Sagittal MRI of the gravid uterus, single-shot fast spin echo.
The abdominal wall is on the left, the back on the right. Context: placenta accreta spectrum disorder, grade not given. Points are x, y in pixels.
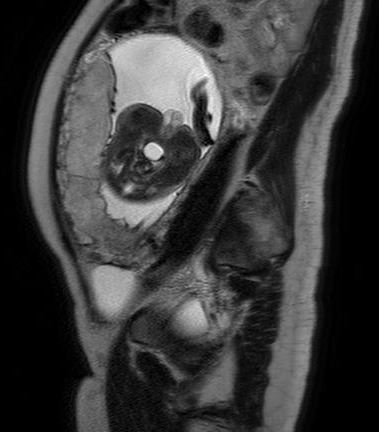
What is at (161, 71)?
Amniotic fluid.
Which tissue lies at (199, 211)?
Iliopsoas muscle.
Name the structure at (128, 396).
Hip or thigh muscle.
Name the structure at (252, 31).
Maternal bowel.
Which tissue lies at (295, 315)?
Subcutaneous fat.